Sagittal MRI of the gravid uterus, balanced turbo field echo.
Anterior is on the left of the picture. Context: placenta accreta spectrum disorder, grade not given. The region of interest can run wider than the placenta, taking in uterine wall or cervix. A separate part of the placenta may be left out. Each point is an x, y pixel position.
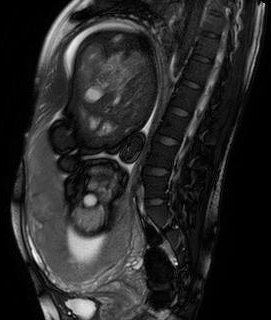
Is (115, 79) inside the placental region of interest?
No.
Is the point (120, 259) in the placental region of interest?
Yes, it lies within the region.